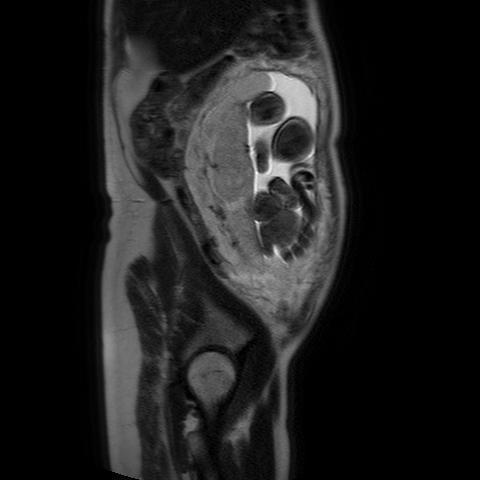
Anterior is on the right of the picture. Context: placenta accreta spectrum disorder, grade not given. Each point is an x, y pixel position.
MRI of the pelvis in pregnancy, sagittal plane, single-shot turbo spin echo (ssh-TSE).
Maternal bowel: (178, 115).
Placenta: (227, 158).
Subcutaneous fat: (136, 239).
Hip bone: (221, 329).
Gluteal muscle: (148, 414).
Hip or thigh muscle: (259, 450) and (215, 452).